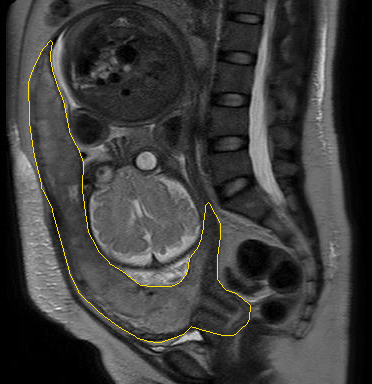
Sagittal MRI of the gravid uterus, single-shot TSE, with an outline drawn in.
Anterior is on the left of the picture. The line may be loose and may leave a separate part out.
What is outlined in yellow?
The region of interest for placenta accreta. It spans about 80% of the picture's height. It fills about 11% of the picture.